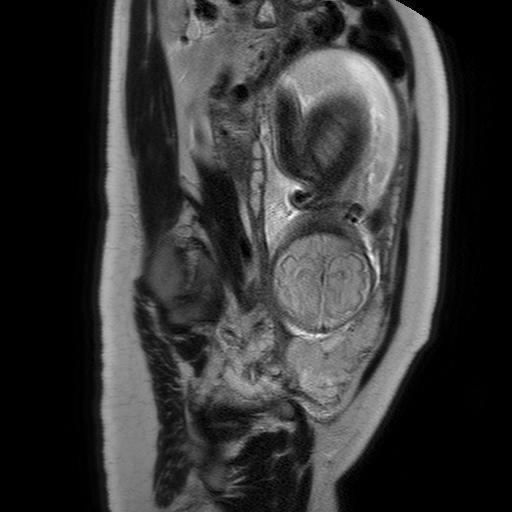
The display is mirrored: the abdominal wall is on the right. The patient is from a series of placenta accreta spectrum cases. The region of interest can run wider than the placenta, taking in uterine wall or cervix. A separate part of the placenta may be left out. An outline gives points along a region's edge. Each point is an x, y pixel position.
Sagittal MRI of a pregnant patient, single-shot turbo spin echo.
The placenta accreta region of interest is at most about 45% as thick as it is long.
Placenta accreta region of interest: outline 378,292 343,331 315,345 302,337 290,343 285,377 300,396 324,406 339,393 374,334 381,308.